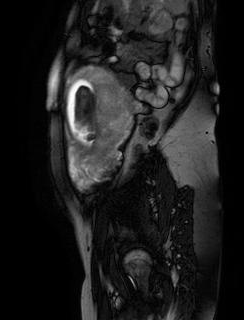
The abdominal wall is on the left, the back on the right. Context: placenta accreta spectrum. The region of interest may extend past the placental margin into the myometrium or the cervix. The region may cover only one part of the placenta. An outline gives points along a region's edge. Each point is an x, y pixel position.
Sagittal MRI of the gravid uterus, BTFE (balanced gradient echo), slices from one side toward the other.
Image 1: placental region of interest, outline (88, 66) (100, 66) (107, 70) (129, 93) (134, 123) (131, 135) (115, 147) (121, 153) (121, 164) (108, 171) (109, 179) (80, 189) (71, 176) (68, 163) (67, 123) (73, 138) (83, 147) (92, 148) (95, 145) (98, 138) (97, 92) (90, 80) (67, 77) (75, 69) (78, 72).
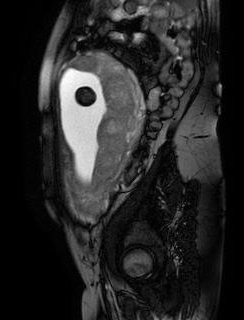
Image 2: region of interest, outline (86, 50) (114, 56) (130, 68) (139, 82) (144, 98) (145, 120) (138, 142) (118, 178) (118, 187) (110, 191) (102, 216) (91, 223) (76, 216) (66, 201) (63, 181) (64, 167) (70, 152) (75, 180) (85, 186) (92, 183) (100, 146) (98, 129) (107, 113) (108, 103) (101, 77) (96, 72) (78, 69) (69, 61).
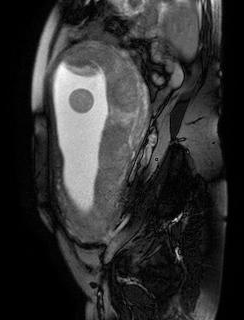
Image 3: region of interest, outline (92, 39) (128, 52) (139, 67) (150, 104) (148, 130) (129, 176) (121, 216) (103, 241) (81, 239) (76, 218) (95, 207) (98, 152) (109, 116) (106, 76) (94, 58) (65, 57) (70, 47).
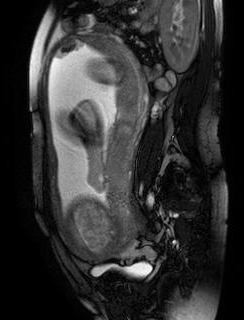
Image 4: region of interest, outline (89, 28) (121, 37) (142, 65) (148, 87) (148, 112) (133, 164) (135, 200) (145, 216) (144, 233) (134, 239) (132, 251) (117, 259) (107, 259) (120, 238) (121, 220) (107, 192) (106, 163) (119, 107) (118, 92) (128, 67) (87, 42) (83, 32).
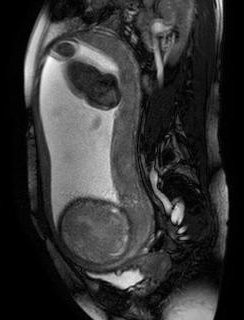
Image 5: region of interest, outline (76, 31) (105, 31) (115, 34) (128, 44) (135, 58) (141, 85) (137, 153) (155, 215) (155, 237) (149, 251) (167, 254) (170, 260) (163, 271) (152, 274) (145, 273) (137, 265) (122, 269) (114, 267) (128, 256) (135, 234) (132, 213) (120, 196) (112, 170) (113, 132) (125, 97) (125, 77) (118, 62) (108, 52) (75, 37).
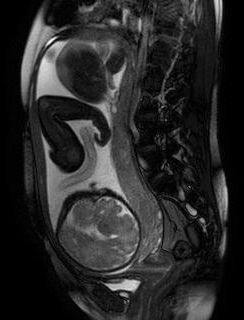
Image 6: region of interest, outline (88, 26) (120, 31) (131, 43) (135, 61) (135, 80) (128, 111) (129, 131) (141, 173) (164, 214) (161, 248) (171, 254) (174, 263) (173, 269) (166, 278) (157, 284) (153, 284) (139, 275) (120, 275) (133, 266) (143, 241) (138, 213) (118, 177) (113, 158) (114, 121) (119, 92) (127, 66) (127, 52) (123, 45) (117, 41) (59, 39) (66, 30).
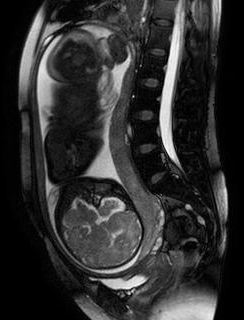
Image 7: region of interest, outline (134, 65) (125, 131) (127, 150) (132, 167) (142, 185) (158, 197) (163, 208) (162, 241) (157, 250) (164, 251) (171, 263) (169, 280) (164, 283) (155, 283) (150, 275) (134, 274) (126, 277) (137, 262) (143, 248) (144, 220) (114, 162) (109, 145) (109, 128) (122, 89) (123, 78) (129, 68).
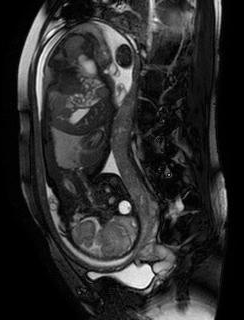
Image 8: region of interest, outline (137, 83) (130, 148) (135, 163) (158, 204) (160, 224) (157, 233) (159, 243) (154, 253) (133, 261) (145, 227) (123, 179) (112, 144) (112, 134) (117, 112).
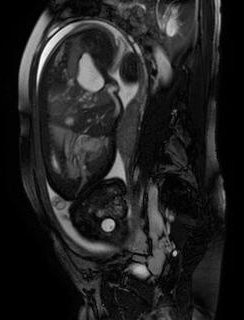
Image 9: region of interest, outline (136, 97) (145, 98) (145, 103) (133, 156) (131, 161) (127, 162) (116, 144) (117, 132) (125, 111).
The region is largest on image 3.